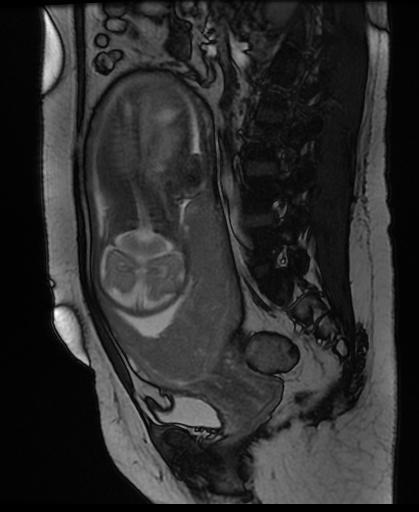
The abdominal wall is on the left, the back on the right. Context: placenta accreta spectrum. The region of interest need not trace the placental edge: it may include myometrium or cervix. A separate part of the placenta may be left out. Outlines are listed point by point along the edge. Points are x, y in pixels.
Sagittal MRI of a pregnant patient, balanced SSFP.
The placenta accreta region of interest fills about 8% of the picture. It spans about 50% of the picture's height.
Placenta accreta region of interest: outline 216,188 241,288 243,317 234,341 248,367 281,380 277,406 248,433 204,396 139,377 101,310 101,300 134,333 152,340 168,331 193,291 187,204.